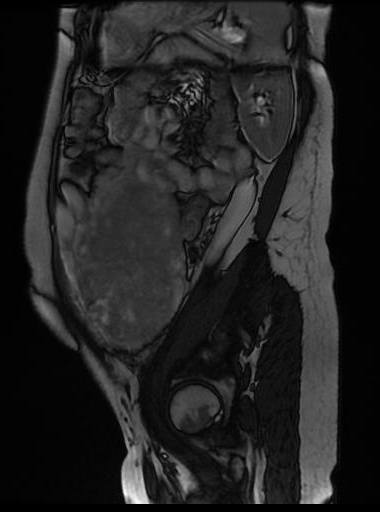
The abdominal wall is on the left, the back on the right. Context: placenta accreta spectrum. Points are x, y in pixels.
MRI of the pelvis in pregnancy, sagittal plane, BTFE (balanced gradient echo).
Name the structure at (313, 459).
Subcutaneous fat.
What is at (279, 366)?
Gluteal muscle.
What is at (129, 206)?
Placenta.
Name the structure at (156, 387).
Iliopsoas muscle.
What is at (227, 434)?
Hip bone.